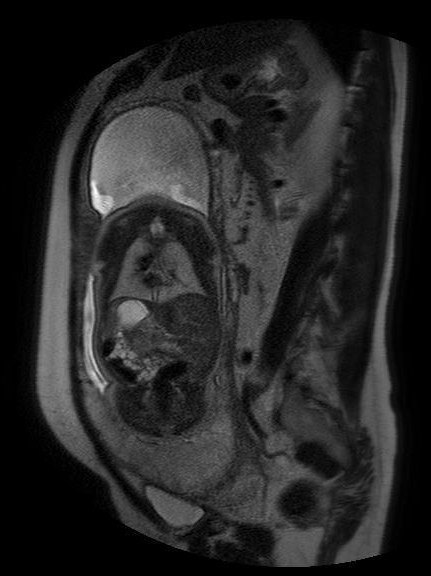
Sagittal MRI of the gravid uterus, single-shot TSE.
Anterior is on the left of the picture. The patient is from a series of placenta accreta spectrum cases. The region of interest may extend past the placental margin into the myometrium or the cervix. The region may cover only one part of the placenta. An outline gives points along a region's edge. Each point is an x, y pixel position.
{"placental region of interest": "outline 230,365 231,410 243,464 234,477 213,487 185,492 143,478 119,464 94,427 84,395 87,378 112,416 135,439 187,443 204,434 219,413"}
From top to bottom the region covers roughly 20% of the picture.